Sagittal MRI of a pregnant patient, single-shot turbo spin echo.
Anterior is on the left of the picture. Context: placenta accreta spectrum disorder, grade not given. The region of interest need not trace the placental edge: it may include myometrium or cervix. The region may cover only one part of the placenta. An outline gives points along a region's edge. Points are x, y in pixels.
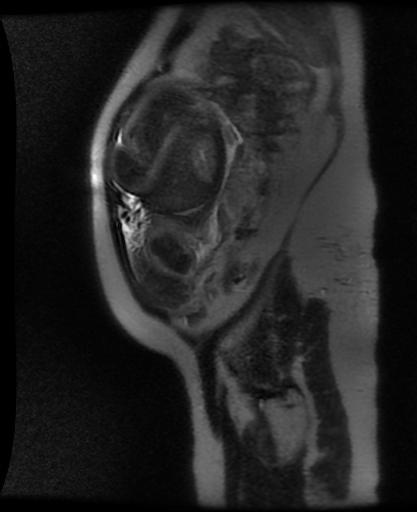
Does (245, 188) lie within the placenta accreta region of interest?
Yes, it is inside.
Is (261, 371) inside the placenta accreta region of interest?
No, it lies outside the region.
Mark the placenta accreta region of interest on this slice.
Placenta accreta region of interest: outline (246, 140) (251, 140) (269, 166) (265, 193) (243, 226) (219, 241) (220, 199).